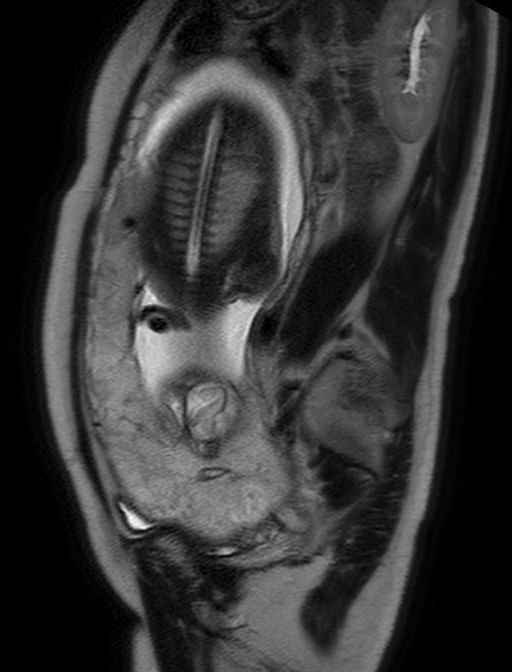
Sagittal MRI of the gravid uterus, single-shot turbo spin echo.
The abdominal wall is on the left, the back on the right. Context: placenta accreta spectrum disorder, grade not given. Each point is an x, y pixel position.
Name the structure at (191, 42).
Maternal bowel.
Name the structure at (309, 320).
Iliopsoas muscle.
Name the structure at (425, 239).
Paraspinal muscle.
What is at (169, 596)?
Hip or thigh muscle.
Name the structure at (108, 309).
Placenta.